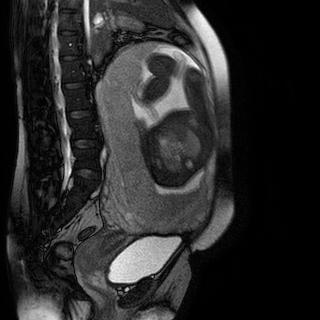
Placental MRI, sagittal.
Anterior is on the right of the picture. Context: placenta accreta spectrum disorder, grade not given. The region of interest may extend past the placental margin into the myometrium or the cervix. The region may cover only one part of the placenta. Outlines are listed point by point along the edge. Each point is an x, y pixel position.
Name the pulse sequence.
Balanced turbo field echo.
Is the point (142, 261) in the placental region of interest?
No, it is outside.
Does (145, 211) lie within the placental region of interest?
Yes.
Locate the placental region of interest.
Placental region of interest: outline 157,40 137,41 115,51 97,83 107,145 100,201 103,225 75,249 79,275 105,268 140,236 192,229 203,222 211,208 214,184 210,175 194,192 159,195 141,163 129,93 141,59.